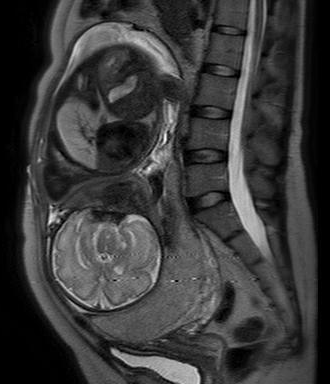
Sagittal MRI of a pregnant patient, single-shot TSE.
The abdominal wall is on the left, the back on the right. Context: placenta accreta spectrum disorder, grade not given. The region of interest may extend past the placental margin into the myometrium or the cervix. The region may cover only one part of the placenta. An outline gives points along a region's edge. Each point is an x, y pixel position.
{"region of interest for placenta accreta": "outline 177,158 183,203 219,269 220,300 192,334 220,338 222,354 214,363 116,343 93,331 79,315 109,315 138,306 165,276 166,184 171,162"}
At its thickest the region measures about 30% of its long extent. From top to bottom the region covers roughly 55% of the picture.